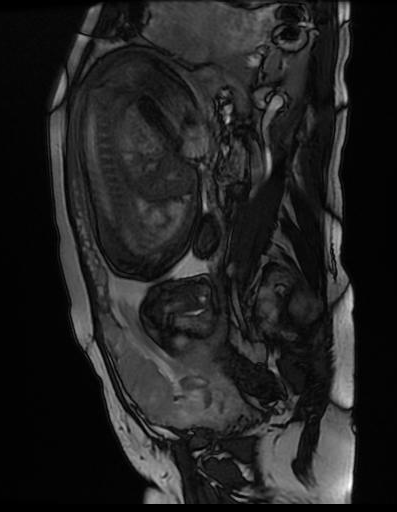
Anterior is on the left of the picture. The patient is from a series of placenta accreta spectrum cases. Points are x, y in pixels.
Placental MRI, sagittal, balanced SSFP.
Position of the paraspinal muscle: (316, 148) and (308, 203).
Position of the fetal trunk: (138, 170).
Position of the placenta: (140, 374).
Position of the rectum or sigmoid colon: (255, 380).
Position of the subcutaneous fat: (329, 465) and (157, 465).